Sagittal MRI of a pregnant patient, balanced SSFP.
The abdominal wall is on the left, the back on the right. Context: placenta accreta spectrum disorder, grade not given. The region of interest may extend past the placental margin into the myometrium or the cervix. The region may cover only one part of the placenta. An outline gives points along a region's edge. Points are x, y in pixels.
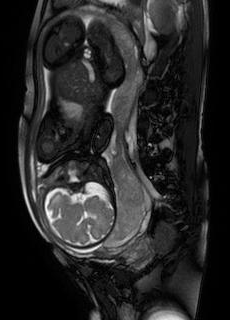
Position of the region of interest for placenta accreta: outline 109,13 127,23 138,39 144,76 122,137 136,176 147,194 150,214 148,228 131,245 111,258 105,258 96,255 118,220 118,195 113,175 113,154 118,140 115,100 127,74 127,58 113,33.
- The region spans about 75% of the picture's height.
- It fills about 7% of the picture.